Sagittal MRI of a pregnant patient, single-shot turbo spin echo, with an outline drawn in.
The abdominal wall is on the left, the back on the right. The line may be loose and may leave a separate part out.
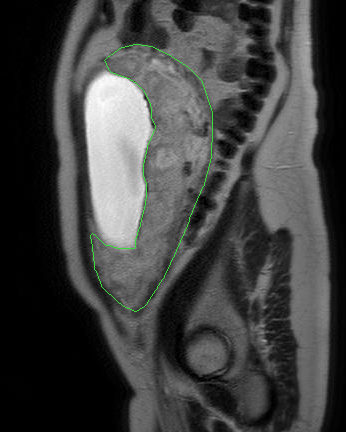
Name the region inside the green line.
The placental region of interest. It fills about 10% of the picture. It spans about 60% of the picture's height.